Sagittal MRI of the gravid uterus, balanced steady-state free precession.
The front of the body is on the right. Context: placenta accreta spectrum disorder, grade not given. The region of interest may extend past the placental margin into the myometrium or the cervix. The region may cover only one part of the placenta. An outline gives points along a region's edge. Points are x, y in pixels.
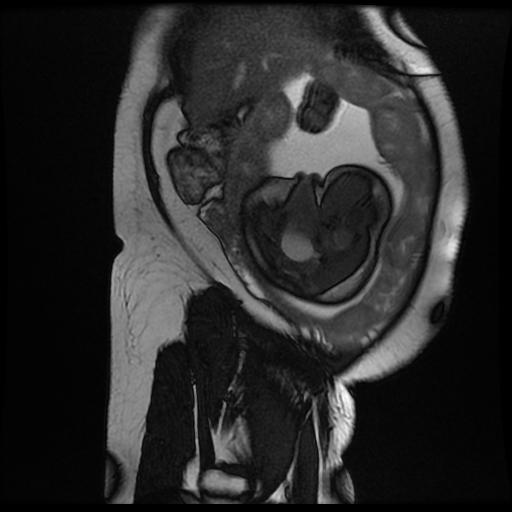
From top to bottom the placental region of interest covers roughly 55% of the picture.
{"placental region of interest": "outline 342,58 325,58 312,71 348,100 367,107 377,139 403,176 408,197 406,214 391,235 375,288 359,304 331,319 305,321 321,330 332,352 363,345 406,304 423,261 438,191 433,145 421,102 407,83"}